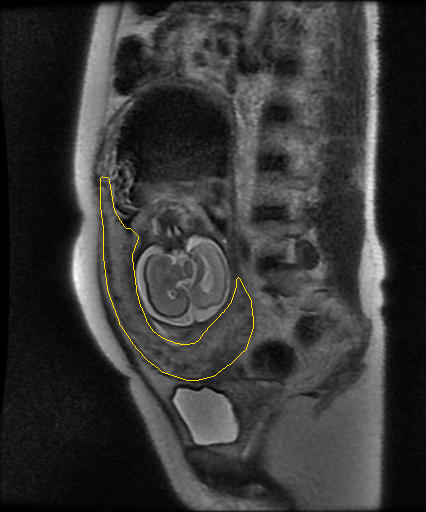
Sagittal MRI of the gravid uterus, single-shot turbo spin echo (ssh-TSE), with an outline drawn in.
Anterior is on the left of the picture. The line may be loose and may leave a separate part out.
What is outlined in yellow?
The placental region of interest. It fills about 4% of the picture.